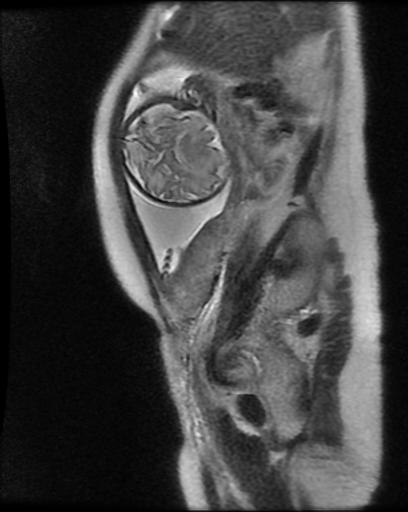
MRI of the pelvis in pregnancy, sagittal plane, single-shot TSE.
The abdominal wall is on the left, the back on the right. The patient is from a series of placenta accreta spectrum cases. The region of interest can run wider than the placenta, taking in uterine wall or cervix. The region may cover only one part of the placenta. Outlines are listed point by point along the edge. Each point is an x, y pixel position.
The placental region of interest takes up about 2% of the picture's area. It is at most about 35% as thick as it is long.
{"placental region of interest": "outline (224, 213) (223, 244) (212, 287) (200, 314) (177, 321) (164, 308) (158, 292) (181, 268) (199, 231)"}